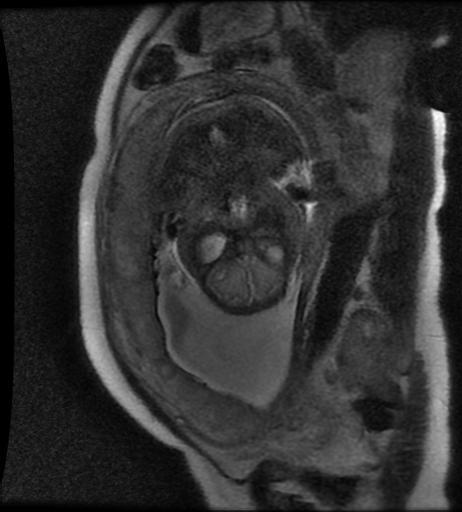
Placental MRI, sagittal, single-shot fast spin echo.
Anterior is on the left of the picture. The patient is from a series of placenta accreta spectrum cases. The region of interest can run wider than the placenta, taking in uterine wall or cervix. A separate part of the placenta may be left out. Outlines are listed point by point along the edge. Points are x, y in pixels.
The placenta accreta region of interest is at most about 15% as thick as it is long.
Placenta accreta region of interest: outline 114,176 145,221 163,345 177,368 272,413 269,426 250,442 219,443 200,430 151,390 122,350 110,312 107,272 106,219.